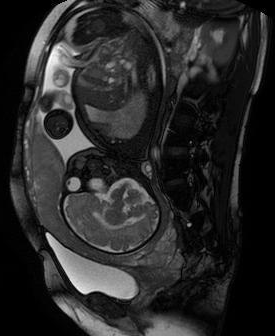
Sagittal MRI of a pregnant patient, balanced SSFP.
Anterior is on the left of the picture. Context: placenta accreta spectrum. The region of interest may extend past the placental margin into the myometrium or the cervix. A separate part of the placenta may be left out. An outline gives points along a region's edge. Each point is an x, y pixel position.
Region of interest for placenta accreta: outline 33,117 63,160 54,205 71,235 104,255 122,257 142,249 157,235 162,222 161,206 152,185 152,181 157,179 175,215 183,244 182,253 186,260 179,277 168,286 148,293 129,269 83,256 45,229 27,199 23,178 24,129 27,120.
- The region spans about 50% of the picture's height.
- It fills about 8% of the picture.